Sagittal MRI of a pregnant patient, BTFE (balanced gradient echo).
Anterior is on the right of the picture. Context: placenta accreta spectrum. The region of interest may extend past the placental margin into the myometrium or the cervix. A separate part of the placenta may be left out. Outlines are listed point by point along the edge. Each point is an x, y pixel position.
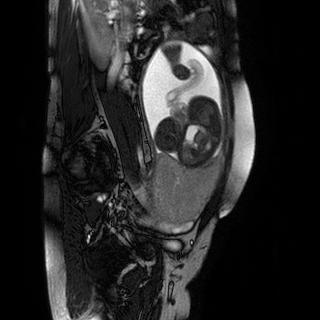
Region of interest for placenta accreta: outline 167,153 151,153 144,194 148,215 143,219 165,232 182,232 192,227 213,193 224,157 220,155 206,167 187,168.
The region is at most about 60% as thick as it is long.